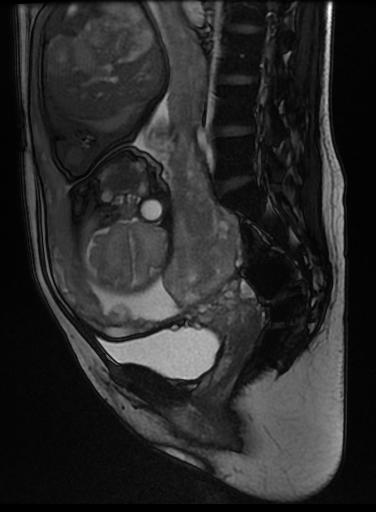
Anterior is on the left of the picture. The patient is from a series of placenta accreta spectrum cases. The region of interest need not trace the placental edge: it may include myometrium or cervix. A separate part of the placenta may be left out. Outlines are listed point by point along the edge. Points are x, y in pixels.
MRI of the pelvis in pregnancy, sagittal plane, balanced steady-state free precession.
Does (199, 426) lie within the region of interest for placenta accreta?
No, it is outside.
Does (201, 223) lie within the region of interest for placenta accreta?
Yes, it is inside.
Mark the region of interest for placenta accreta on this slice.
Region of interest for placenta accreta: outline 172,3 191,28 207,66 197,147 205,157 210,185 219,202 236,214 236,276 189,309 172,300 163,284 175,255 176,138 170,113 173,69 159,11.